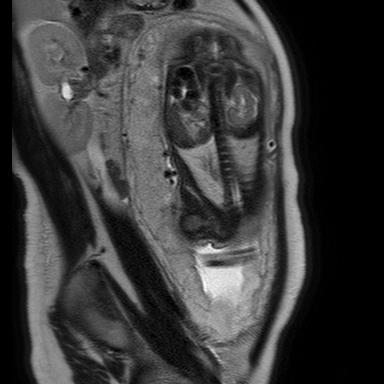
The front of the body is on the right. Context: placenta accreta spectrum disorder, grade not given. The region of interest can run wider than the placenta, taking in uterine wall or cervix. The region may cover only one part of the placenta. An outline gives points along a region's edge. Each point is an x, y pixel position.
MRI of the pelvis in pregnancy, sagittal plane, single-shot turbo spin echo (ssh-TSE).
The placental region of interest spans about 85% of the picture's height. It takes up about 7% of the picture's area.
Position of the placental region of interest: outline 182,15 166,16 146,27 130,51 122,88 124,158 138,226 199,333 214,341 195,260 173,233 167,216 169,184 155,127 162,45 181,29 212,25.